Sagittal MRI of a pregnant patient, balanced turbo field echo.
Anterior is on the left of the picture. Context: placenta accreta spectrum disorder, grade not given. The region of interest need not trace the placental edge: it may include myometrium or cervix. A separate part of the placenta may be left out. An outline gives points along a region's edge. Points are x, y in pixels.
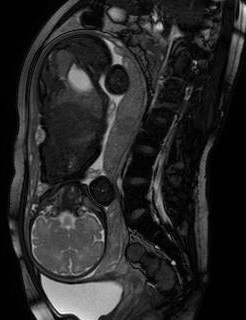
Position of the placental region of interest: outline 117,42 128,48 139,64 145,82 147,102 121,178 128,242 112,272 95,279 107,249 108,209 117,196 117,187 105,169 104,154 119,104 126,95 130,82 124,56 116,51.
- The region takes up about 6% of the picture's area.